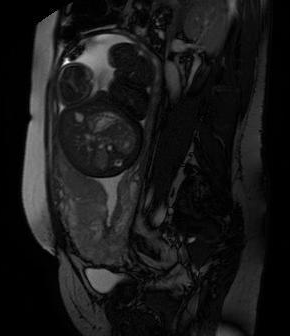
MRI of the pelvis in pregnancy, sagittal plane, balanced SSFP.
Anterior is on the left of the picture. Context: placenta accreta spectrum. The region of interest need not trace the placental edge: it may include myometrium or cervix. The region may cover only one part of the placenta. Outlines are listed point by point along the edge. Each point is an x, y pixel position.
The region of interest for placenta accreta fills about 6% of the picture.
Region of interest for placenta accreta: outline (55, 138) (57, 148) (69, 169) (81, 178) (98, 184) (107, 224) (115, 206) (120, 177) (129, 170) (143, 171) (130, 230) (128, 265) (113, 266) (87, 260) (75, 251) (68, 239) (55, 200).